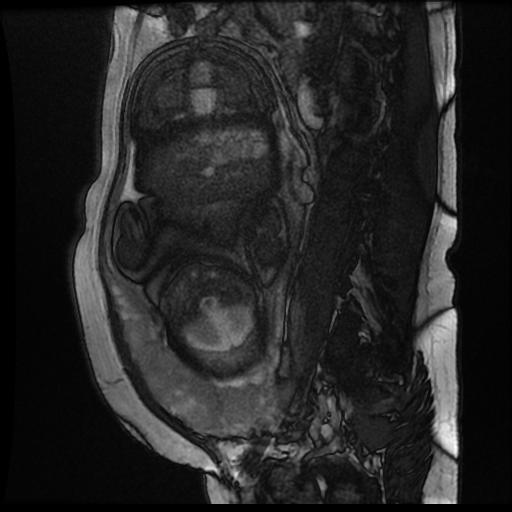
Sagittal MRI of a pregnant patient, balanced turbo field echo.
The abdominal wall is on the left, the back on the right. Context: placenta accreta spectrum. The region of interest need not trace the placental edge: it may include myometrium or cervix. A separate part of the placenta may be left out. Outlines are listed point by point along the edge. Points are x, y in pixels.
Measurements: The region of interest for placenta accreta spans about 35% of the picture's height.
Position of the region of interest for placenta accreta: outline 103,267 145,300 164,341 213,384 252,379 271,350 275,419 244,435 224,436 194,431 161,405 144,382.